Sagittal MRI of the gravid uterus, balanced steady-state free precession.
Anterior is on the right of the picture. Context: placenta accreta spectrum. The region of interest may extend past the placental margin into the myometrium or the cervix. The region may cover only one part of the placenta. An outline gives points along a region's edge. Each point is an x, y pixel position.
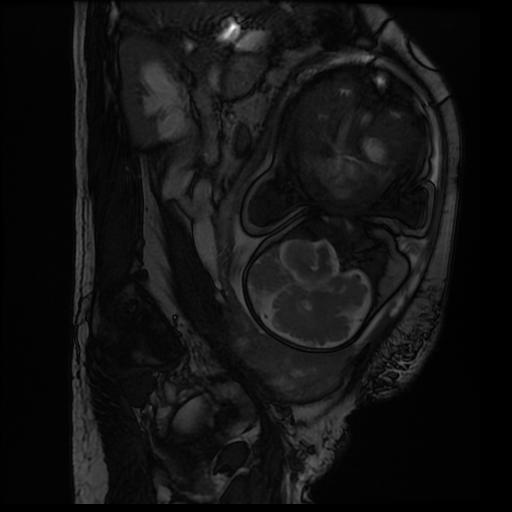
The placenta accreta region of interest is at most about 35% as thick as it is long.
Position of the placenta accreta region of interest: outline 220,304 222,325 235,352 278,394 301,402 338,387 364,348 295,351 262,336.